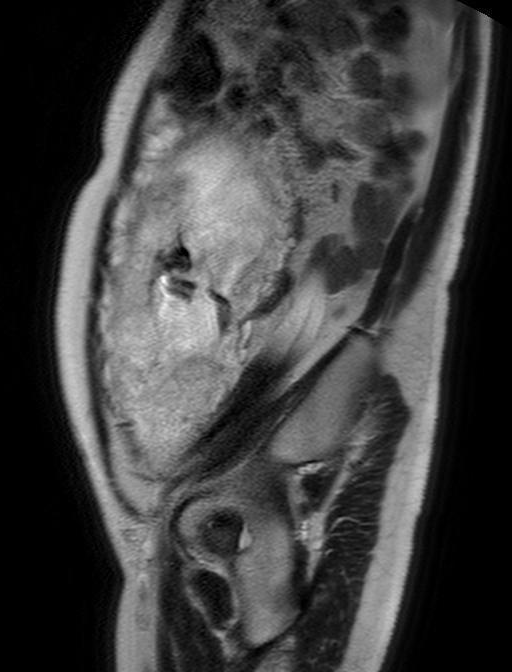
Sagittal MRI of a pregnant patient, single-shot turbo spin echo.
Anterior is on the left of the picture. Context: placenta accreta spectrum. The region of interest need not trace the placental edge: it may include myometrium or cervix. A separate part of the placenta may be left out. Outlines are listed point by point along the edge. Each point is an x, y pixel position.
{"placenta accreta region of interest": "outline 158,175 174,189 174,208 152,288 156,335 196,359 217,344 243,277 279,241 237,361 182,454 165,467 131,455 107,411 97,365 114,224"}
From top to bottom the region covers roughly 45% of the picture.